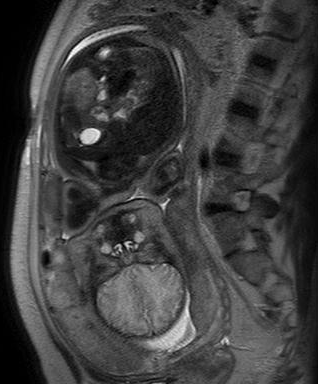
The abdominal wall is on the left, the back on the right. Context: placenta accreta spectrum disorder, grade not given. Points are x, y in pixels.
Sagittal MRI of the gravid uterus, single-shot TSE.
Iliopsoas muscle: (225, 67).
Maternal vertebral body: (239, 108), (224, 157) and (227, 229).
Fetal trunk: (151, 127) and (116, 155).
Amniotic fluid: (179, 333).